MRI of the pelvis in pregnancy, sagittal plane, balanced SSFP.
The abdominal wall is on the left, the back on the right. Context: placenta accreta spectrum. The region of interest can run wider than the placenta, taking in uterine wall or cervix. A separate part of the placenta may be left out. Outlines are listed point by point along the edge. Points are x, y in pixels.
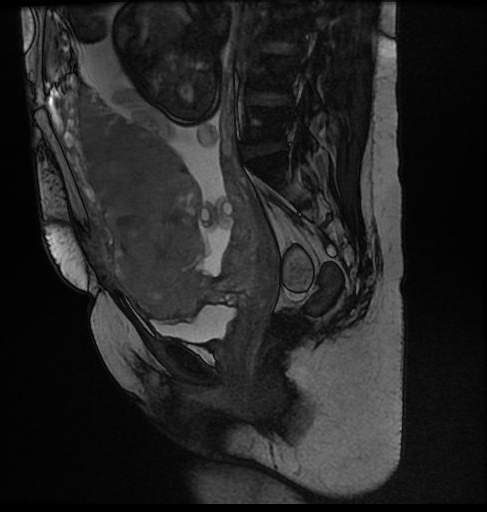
Position of the region of interest for placenta accreta: outline (81, 83) (179, 157) (199, 195) (197, 257) (214, 275) (234, 232) (223, 152) (235, 122) (240, 163) (279, 256) (276, 300) (268, 310) (254, 314) (207, 305) (190, 323) (152, 322) (108, 288) (88, 250) (85, 209) (57, 128).
Measurements: From top to bottom the region covers roughly 45% of the picture.